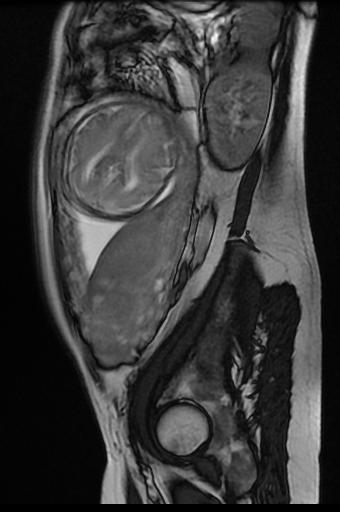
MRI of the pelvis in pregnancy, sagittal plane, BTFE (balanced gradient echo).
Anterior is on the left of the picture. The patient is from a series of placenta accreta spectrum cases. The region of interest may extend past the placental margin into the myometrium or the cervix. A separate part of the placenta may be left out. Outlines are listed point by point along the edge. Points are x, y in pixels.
Measurements: At its thickest the region of interest for placenta accreta measures about 40% of its long extent.
Region of interest for placenta accreta: outline (195, 179) (164, 319) (132, 363) (103, 368) (79, 325) (104, 250) (128, 223).